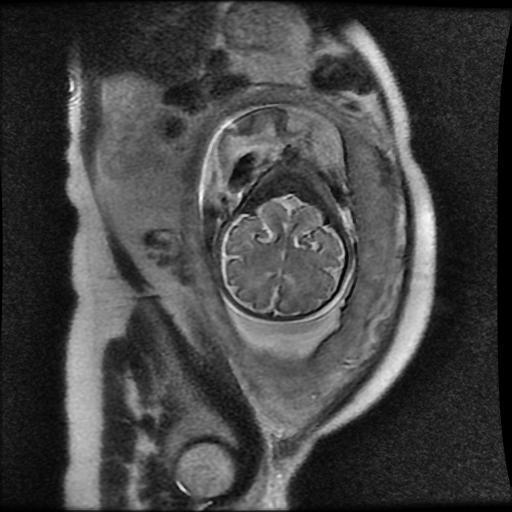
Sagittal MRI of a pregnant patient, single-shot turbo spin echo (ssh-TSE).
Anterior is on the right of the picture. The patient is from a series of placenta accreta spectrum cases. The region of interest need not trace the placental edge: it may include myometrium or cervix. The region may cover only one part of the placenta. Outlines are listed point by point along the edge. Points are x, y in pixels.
Position of the region of interest for placenta accreta: outline 346,122 338,128 360,273 337,325 306,364 258,361 237,352 237,366 275,406 325,393 353,375 374,348 404,265 404,192 383,145.
- The region spans about 55% of the picture's height.